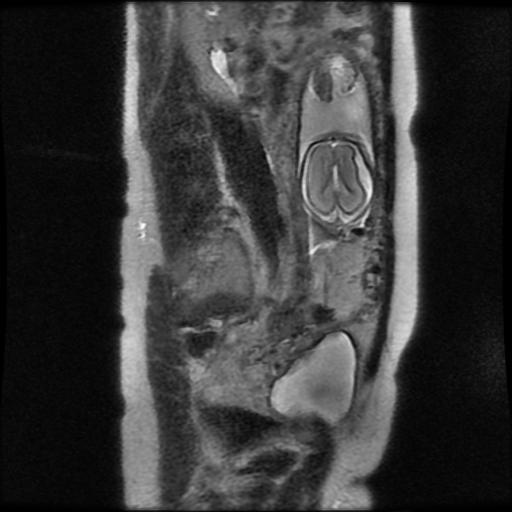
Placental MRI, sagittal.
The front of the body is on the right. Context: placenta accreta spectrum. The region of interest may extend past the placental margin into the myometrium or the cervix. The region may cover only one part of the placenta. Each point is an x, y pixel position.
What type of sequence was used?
Single-shot turbo spin echo.
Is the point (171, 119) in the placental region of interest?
No, it is outside.
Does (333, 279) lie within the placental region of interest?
Yes, it is inside.